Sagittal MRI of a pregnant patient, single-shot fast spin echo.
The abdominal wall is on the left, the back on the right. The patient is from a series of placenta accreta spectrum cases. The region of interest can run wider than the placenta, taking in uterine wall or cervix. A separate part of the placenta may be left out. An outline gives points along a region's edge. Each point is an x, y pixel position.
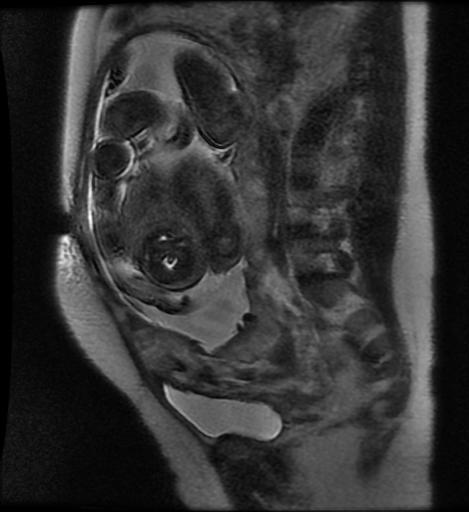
The placental region of interest takes up about 7% of the picture's area. It spans about 55% of the picture's height.
{"placental region of interest": "outline (257, 111) (285, 253) (329, 373) (318, 394) (292, 386) (268, 401) (170, 378) (146, 362) (127, 315) (190, 338) (208, 355) (230, 346) (252, 314) (246, 206) (230, 168)"}